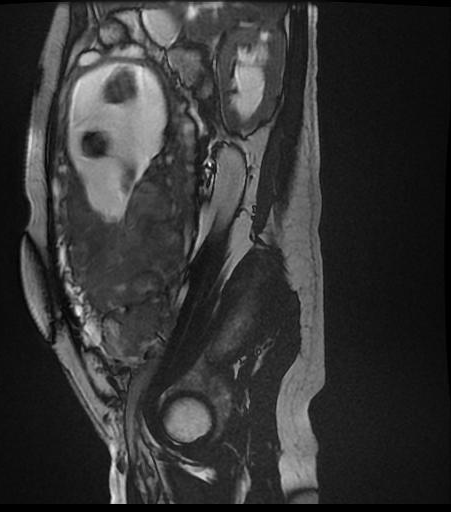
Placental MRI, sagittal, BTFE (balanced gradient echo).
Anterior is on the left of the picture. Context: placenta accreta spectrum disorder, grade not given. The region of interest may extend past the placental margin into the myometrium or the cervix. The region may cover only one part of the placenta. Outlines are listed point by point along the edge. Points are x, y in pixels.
- The placental region of interest takes up about 9% of the picture's area.
- It spans about 50% of the picture's height.
Position of the placental region of interest: outline 177,111 186,113 199,135 201,187 193,223 182,233 186,255 165,325 143,353 121,358 83,336 62,280 63,133 92,207 112,222 125,217 129,191 173,132.